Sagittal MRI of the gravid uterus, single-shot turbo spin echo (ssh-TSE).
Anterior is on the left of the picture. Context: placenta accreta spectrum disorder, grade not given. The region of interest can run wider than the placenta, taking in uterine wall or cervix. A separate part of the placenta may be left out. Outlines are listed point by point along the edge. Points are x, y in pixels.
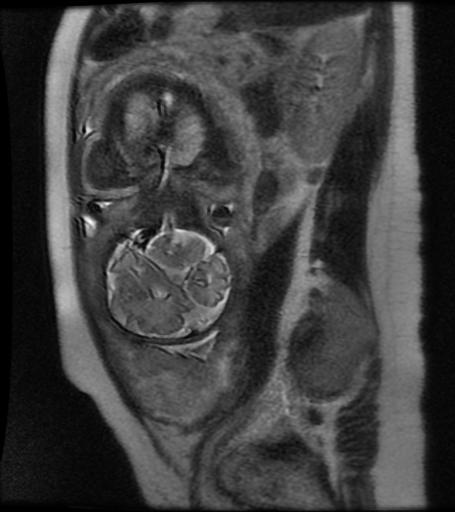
The region of interest for placenta accreta spans about 40% of the picture's height. It takes up about 5% of the picture's area.
Position of the region of interest for placenta accreta: outline (238, 215) (250, 250) (241, 382) (230, 407) (213, 424) (183, 428) (135, 409) (111, 371) (94, 306) (118, 336) (176, 355) (207, 356) (217, 345) (237, 296) (228, 235).